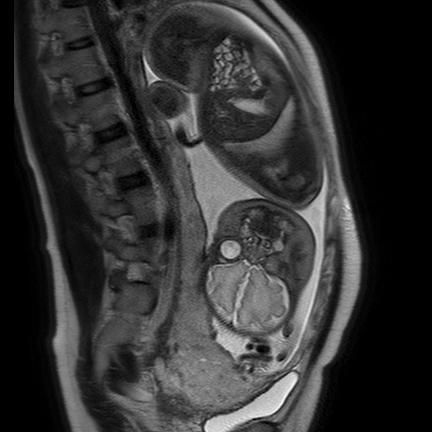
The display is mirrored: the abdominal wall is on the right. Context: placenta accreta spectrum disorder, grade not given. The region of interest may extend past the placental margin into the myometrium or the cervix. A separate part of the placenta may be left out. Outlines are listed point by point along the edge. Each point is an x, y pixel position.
Placental MRI, sagittal, single-shot TSE.
Position of the region of interest for placenta accreta: outline 158,121 154,124 172,173 179,208 179,271 177,303 165,329 155,372 169,420 177,424 196,423 244,403 271,383 272,376 244,373 214,339 211,317 197,283 204,225 191,195 179,149 166,125.
- At its thickest the region measures about 25% of its long extent.